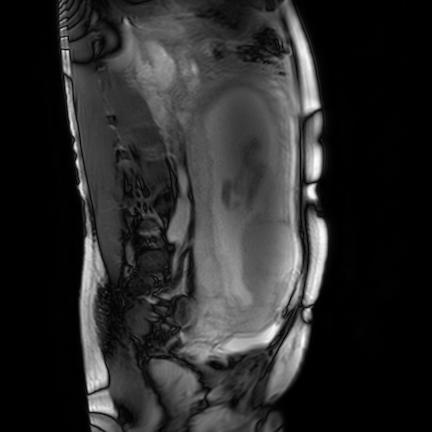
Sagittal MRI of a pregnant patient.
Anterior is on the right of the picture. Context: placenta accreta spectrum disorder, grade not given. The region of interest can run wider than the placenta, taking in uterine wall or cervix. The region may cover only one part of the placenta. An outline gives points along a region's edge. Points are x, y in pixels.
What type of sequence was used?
Balanced turbo field echo.
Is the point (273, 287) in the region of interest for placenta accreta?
Yes.
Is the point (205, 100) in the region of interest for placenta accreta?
No, it lies outside the region.
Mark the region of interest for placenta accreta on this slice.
Region of interest for placenta accreta: outline 283,173 278,176 265,212 256,217 247,237 244,280 253,296 250,307 236,307 226,299 214,260 210,209 206,199 196,202 199,314 191,331 197,338 215,344 235,333 249,333 287,306 302,262 295,187.